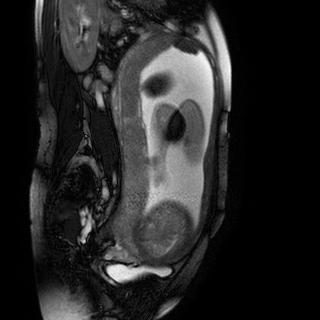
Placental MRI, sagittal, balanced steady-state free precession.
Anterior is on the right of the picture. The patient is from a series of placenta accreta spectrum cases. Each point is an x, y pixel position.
Maternal bowel: (158, 17) and (108, 41).
Maternal kidney: (72, 35).
Amniotic fluid: (184, 87) and (182, 182).
Placenta: (137, 137).
Iliopsoas muscle: (102, 149).
Fetal brain: (164, 217).